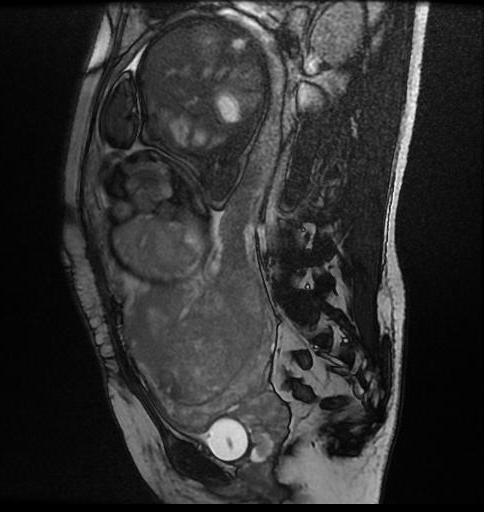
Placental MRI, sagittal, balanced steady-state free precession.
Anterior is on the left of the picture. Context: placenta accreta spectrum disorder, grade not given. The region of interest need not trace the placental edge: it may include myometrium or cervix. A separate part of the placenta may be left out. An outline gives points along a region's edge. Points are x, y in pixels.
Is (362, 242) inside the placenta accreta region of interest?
No, it is outside.
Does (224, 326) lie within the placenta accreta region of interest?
Yes.
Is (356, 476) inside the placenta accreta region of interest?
No, it is outside.
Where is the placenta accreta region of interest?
Placenta accreta region of interest: outline 259,163 268,181 255,242 279,322 269,382 289,407 289,430 281,440 235,416 199,430 177,426 141,383 118,338 118,313 130,299 215,274 226,206.